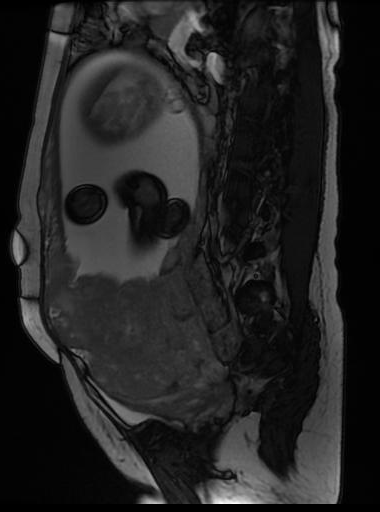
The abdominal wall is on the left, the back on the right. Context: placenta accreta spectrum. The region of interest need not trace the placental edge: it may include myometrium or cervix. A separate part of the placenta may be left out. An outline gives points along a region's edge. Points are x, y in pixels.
MRI of the pelvis in pregnancy, sagittal plane, BTFE (balanced gradient echo).
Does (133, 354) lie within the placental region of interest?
Yes, it is inside.
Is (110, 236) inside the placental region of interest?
No, it lies outside the region.
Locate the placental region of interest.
Placental region of interest: outline 202,204 201,236 186,274 200,329 229,381 222,402 203,413 177,417 134,409 95,384 48,324 44,257 48,263 58,238 74,283 78,277 110,278 115,286 139,278 150,282 193,233.